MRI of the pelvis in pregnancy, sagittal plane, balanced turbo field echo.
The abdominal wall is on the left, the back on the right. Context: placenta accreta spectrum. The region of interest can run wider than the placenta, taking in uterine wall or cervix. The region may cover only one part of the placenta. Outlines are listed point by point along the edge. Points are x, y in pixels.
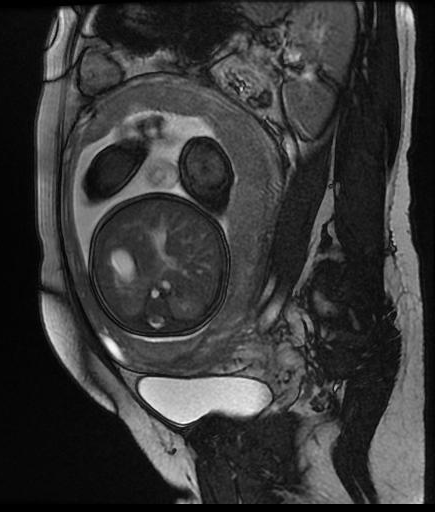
{"placenta accreta region of interest": "outline 162,72 200,81 239,104 267,132 283,166 279,216 256,307 240,343 208,375 134,368 116,330 141,342 184,342 199,335 225,303 232,272 230,219 241,181 229,151 205,115 154,108 127,112 80,146 83,121 102,97 133,76"}
From top to bottom the region covers roughly 60% of the picture.